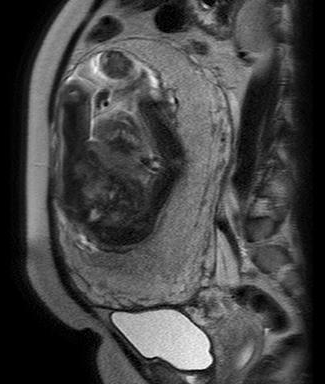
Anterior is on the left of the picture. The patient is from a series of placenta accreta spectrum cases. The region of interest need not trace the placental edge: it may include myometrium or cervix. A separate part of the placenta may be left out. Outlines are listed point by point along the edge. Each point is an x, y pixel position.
Sagittal MRI of a pregnant patient, single-shot fast spin echo.
- The placental region of interest fills about 19% of the picture.
Placental region of interest: outline 150,38 185,49 206,63 231,119 216,212 216,266 207,290 237,302 260,325 259,351 249,363 219,360 203,329 177,308 128,311 98,306 76,286 60,248 57,199 80,244 98,252 123,253 158,233 183,186 188,159 157,74 127,51 103,46.